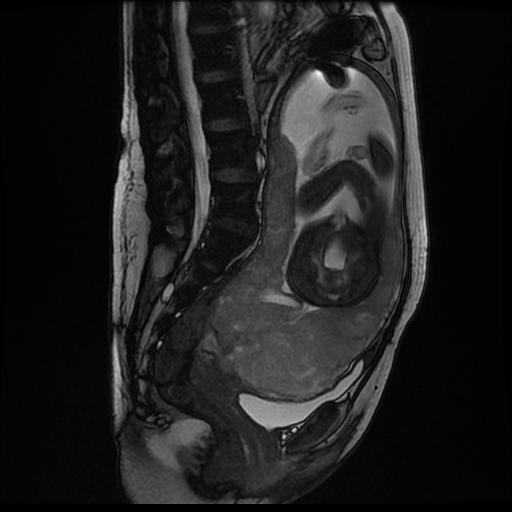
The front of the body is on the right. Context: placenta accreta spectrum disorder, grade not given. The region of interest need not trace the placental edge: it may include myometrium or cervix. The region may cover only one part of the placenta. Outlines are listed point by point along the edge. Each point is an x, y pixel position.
MRI of the pelvis in pregnancy, sagittal plane, two sequences at about the same level.
Image 1, balanced turbo field echo: placental region of interest, outline 276,134 267,134 264,231 216,295 189,363 192,383 208,398 251,394 295,403 332,388 386,322 401,282 396,209 389,217 383,273 359,304 303,313 299,301 283,293 294,164 290,142.
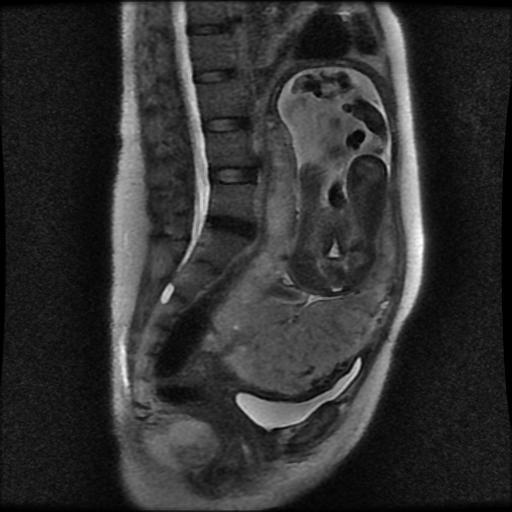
Image 2, single-shot turbo spin echo (ssh-TSE): region of interest, outline 271,116 258,250 211,317 202,347 222,388 301,398 342,375 382,318 398,263 395,217 392,195 363,279 346,295 305,305 306,296 286,276 295,241 295,162 286,132.